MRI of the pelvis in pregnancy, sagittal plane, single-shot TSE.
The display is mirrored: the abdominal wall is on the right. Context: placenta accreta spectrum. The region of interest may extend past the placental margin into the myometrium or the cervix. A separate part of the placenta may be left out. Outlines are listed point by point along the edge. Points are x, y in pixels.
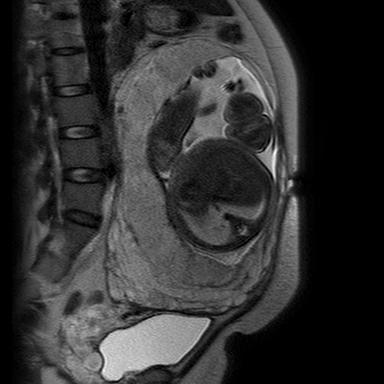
Position of the region of interest for placenta accreta: outline (213, 38) (176, 39) (128, 70) (119, 92) (116, 126) (122, 164) (107, 242) (107, 272) (117, 303) (167, 312) (224, 312) (245, 300) (273, 260) (273, 227) (233, 266) (187, 250) (165, 219) (165, 198) (146, 159) (148, 128) (162, 104) (194, 68) (233, 50).
Measurements: The region is at most about 30% as thick as it is long. From top to bottom the region covers roughly 70% of the picture.